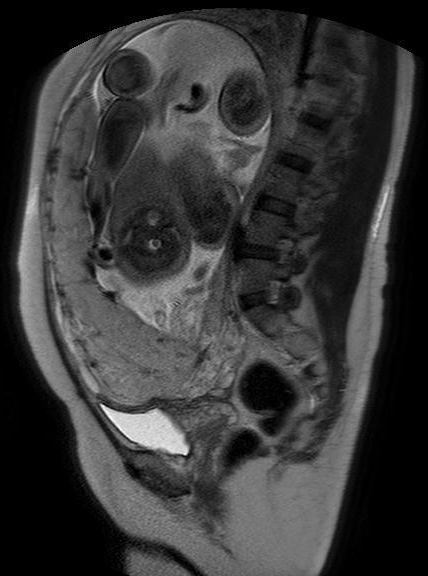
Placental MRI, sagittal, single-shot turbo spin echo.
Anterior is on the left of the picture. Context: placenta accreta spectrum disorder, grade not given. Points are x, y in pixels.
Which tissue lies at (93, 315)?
Placenta.
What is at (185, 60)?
Amniotic fluid.
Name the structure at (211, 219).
Fetal limb.
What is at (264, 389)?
Rectum or sigmoid colon.